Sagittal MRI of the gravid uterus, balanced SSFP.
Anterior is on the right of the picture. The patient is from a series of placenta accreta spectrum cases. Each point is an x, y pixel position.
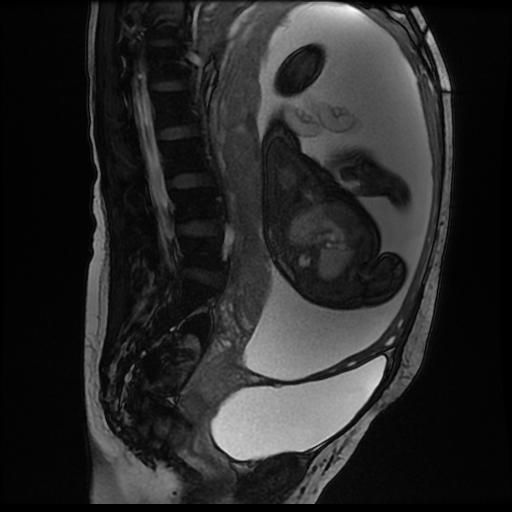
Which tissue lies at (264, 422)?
Maternal bladder.
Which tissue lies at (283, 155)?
Fetal trunk.
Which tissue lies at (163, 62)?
Maternal vertebral body.
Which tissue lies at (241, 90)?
Placenta.